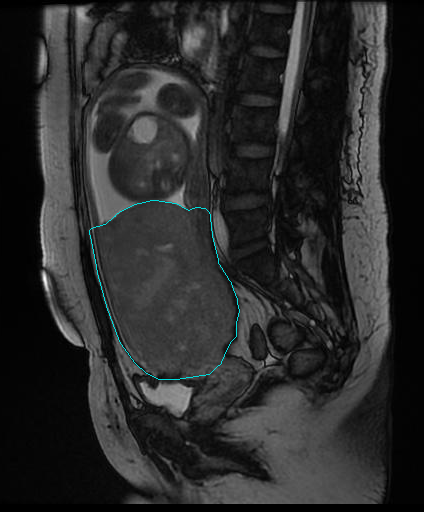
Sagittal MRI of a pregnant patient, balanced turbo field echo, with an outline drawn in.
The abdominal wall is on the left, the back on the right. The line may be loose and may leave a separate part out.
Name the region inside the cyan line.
The placenta accreta region of interest. At its thickest the region measures about 65% of its long extent.